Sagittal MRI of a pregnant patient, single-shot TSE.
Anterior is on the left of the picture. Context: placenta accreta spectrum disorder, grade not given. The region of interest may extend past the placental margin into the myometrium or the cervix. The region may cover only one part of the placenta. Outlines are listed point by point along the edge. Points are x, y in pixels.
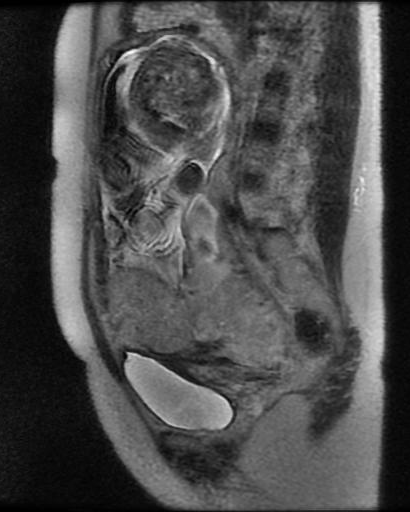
Position of the placenta accreta region of interest: outline 227,152 234,217 290,338 283,377 264,392 242,397 206,388 121,347 102,313 99,289 101,280 125,265 143,267 176,292 182,287 191,260 183,211 207,169.
From top to bottom the region covers roughly 50% of the picture. It fills about 11% of the picture.